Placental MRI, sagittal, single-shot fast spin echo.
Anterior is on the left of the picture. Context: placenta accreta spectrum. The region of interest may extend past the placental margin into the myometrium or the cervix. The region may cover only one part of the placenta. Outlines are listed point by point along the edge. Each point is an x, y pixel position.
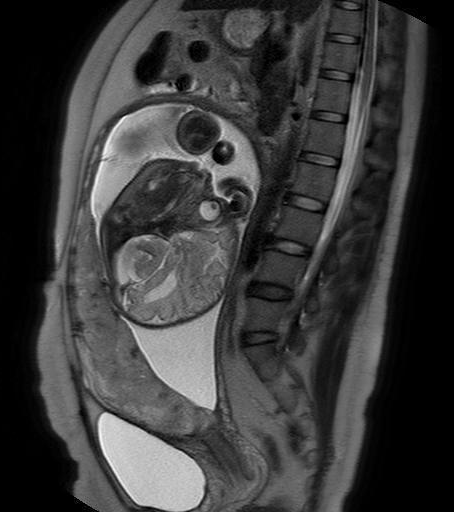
Placental region of interest: outline 88,209 109,305 148,371 200,410 223,405 237,433 260,453 266,484 252,500 230,497 195,457 105,410 85,390 68,263 75,222.
The region fills about 7% of the picture. It spans about 55% of the picture's height.